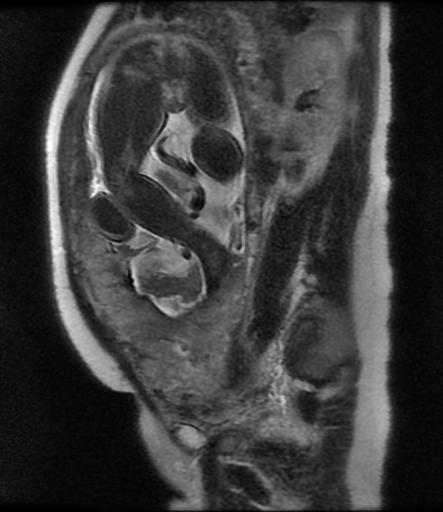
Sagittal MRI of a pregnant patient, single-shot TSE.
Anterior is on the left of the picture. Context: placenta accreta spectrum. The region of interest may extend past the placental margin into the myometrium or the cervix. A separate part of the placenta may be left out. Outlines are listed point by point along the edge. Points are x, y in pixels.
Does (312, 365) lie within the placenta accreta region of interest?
No, it is outside.
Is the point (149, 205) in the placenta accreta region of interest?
No, it lies outside the region.
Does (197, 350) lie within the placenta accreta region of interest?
Yes.
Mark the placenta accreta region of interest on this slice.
Placenta accreta region of interest: outline 77,198 126,286 173,319 206,303 225,284 230,261 241,260 244,313 224,394 213,403 195,410 168,403 95,320 77,282 70,243 69,206.